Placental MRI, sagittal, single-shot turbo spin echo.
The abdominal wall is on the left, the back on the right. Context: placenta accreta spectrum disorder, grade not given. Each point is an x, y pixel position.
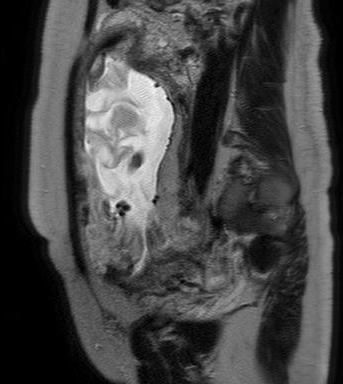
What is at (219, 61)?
Iliopsoas muscle.
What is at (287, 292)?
Gluteal muscle.
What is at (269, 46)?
Paraspinal muscle.
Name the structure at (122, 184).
Amniotic fluid.